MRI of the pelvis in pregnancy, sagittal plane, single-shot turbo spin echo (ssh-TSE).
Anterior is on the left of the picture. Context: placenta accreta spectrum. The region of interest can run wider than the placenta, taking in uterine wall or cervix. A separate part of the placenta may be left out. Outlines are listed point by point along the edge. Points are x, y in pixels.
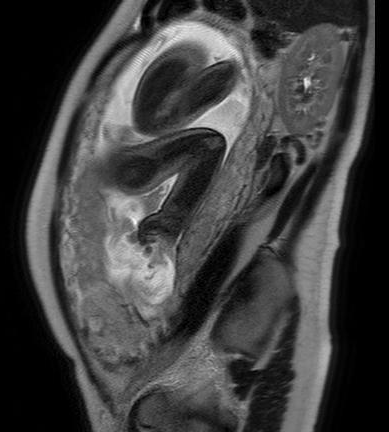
Position of the placenta accreta region of interest: outline 240,138 242,170 248,186 244,202 226,221 200,270 181,289 173,331 130,363 110,367 86,345 64,298 57,272 64,197 82,159 96,180 96,194 101,198 104,277 126,318 146,323 162,314 171,300 185,233.
- The region fills about 8% of the picture.
- It spans about 55% of the picture's height.